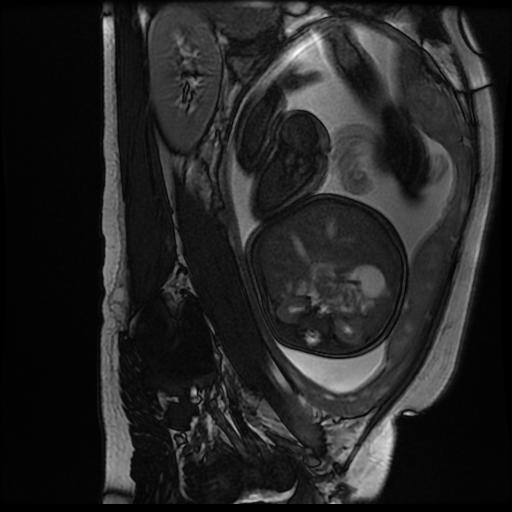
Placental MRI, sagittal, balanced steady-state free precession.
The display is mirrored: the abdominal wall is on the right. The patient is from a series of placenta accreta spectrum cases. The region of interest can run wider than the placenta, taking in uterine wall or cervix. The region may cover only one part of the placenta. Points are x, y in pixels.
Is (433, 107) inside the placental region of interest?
Yes, it is inside.
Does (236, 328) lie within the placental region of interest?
No.